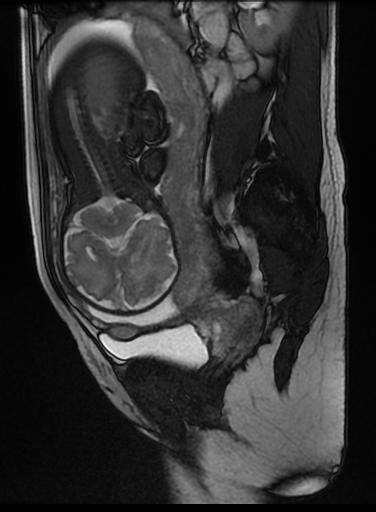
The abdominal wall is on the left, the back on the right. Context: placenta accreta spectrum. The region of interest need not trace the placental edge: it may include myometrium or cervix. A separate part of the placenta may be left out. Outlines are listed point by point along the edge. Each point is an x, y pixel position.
Placental MRI, sagittal, balanced steady-state free precession.
- The region of interest for placenta accreta fills about 6% of the picture.
- From top to bottom the region covers roughly 55% of the picture.
Region of interest for placenta accreta: outline 137,20 150,20 172,38 194,67 207,97 210,127 203,195 219,259 212,287 203,302 188,312 177,305 173,292 181,273 161,193 173,122 136,39.